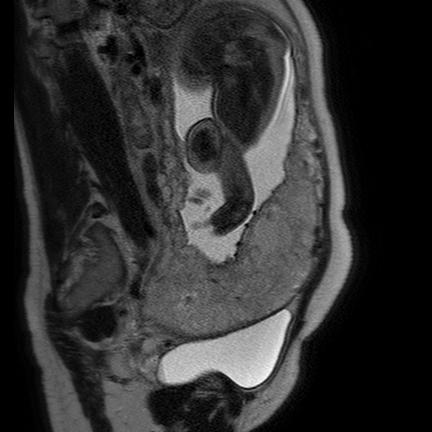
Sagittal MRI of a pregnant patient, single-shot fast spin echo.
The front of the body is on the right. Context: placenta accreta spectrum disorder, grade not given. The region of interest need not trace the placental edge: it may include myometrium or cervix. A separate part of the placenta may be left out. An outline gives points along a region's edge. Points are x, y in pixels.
Position of the placental region of interest: outline 298,143 284,183 250,221 240,253 229,264 211,267 188,248 174,209 168,211 161,247 145,282 142,305 148,323 181,337 214,335 270,316 298,292 323,261 325,211 320,168.
From top to bottom the region covers roughly 45% of the picture. It takes up about 10% of the picture's area.